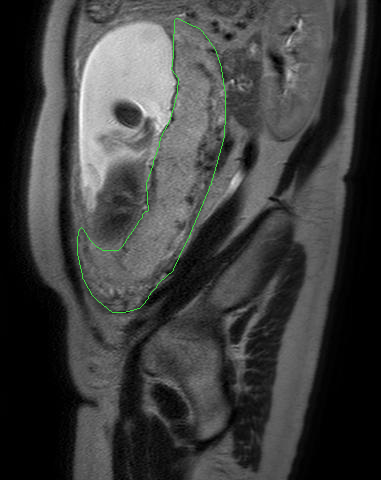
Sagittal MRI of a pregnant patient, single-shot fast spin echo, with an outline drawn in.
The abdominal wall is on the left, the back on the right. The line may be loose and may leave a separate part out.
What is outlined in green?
The region of interest for placenta accreta. At its thickest the region measures about 20% of its long extent.